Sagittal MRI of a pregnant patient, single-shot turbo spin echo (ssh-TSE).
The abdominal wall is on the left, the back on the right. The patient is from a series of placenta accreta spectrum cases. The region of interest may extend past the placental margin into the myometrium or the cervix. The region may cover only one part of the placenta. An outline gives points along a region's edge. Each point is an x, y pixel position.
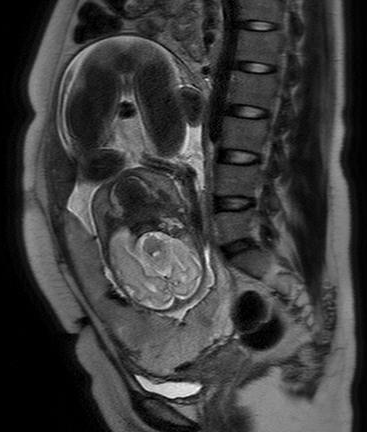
{"region of interest for placenta accreta": "outline 64,208 90,237 107,284 120,299 182,325 184,315 216,282 215,255 232,278 232,328 224,340 249,354 236,376 216,383 161,378 142,370 85,298 57,234"}
The region fills about 7% of the picture.